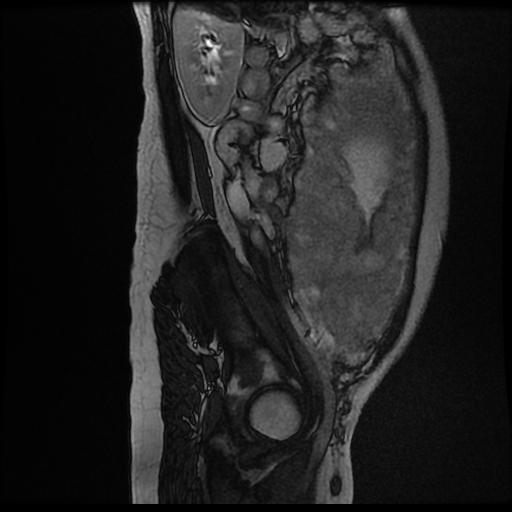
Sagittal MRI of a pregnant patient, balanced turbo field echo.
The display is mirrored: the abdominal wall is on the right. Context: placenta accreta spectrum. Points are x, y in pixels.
Maternal kidney: (209, 109).
Placenta: (310, 294).
Iliopsoas muscle: (268, 316).
Gluteal muscle: (205, 316).
Femoral head: (273, 414).